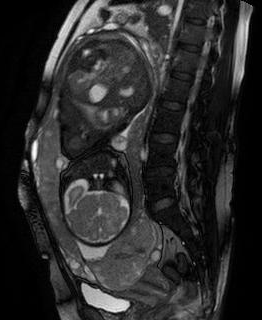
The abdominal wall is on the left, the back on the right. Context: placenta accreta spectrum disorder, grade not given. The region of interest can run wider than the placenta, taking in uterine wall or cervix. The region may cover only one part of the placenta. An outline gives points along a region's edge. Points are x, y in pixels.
Sagittal MRI of the gravid uterus, balanced steady-state free precession.
Placenta accreta region of interest: outline (50, 106) (56, 106) (58, 122) (55, 160) (62, 224) (84, 259) (93, 263) (106, 257) (129, 225) (134, 201) (130, 135) (133, 123) (151, 108) (138, 154) (144, 209) (161, 225) (162, 256) (157, 268) (174, 284) (167, 301) (150, 305) (72, 276) (46, 216) (32, 164) (31, 141).
The region fills about 11% of the picture. From top to bottom the region covers roughly 60% of the picture.